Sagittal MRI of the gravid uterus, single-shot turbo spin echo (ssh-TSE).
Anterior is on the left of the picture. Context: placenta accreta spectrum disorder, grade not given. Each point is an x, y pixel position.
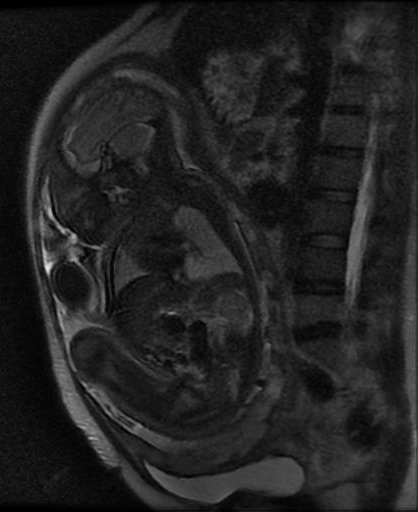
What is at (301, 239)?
Maternal vertebral body.
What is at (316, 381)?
Rectum or sigmoid colon.
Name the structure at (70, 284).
Fetal limb.
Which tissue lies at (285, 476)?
Maternal bladder.
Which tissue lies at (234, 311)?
Fetal trunk.